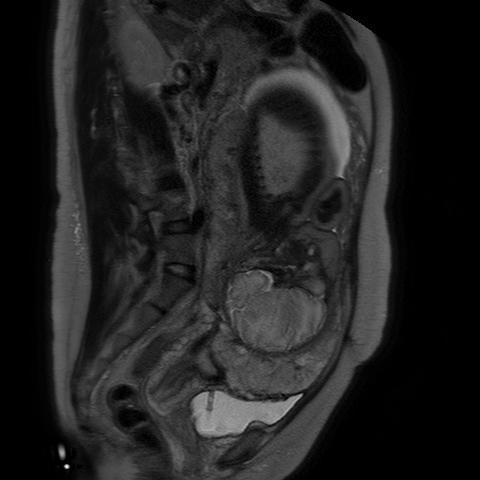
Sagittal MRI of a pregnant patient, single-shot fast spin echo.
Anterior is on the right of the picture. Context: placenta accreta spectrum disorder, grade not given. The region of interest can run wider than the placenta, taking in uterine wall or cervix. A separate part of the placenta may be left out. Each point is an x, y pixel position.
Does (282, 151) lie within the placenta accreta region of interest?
No.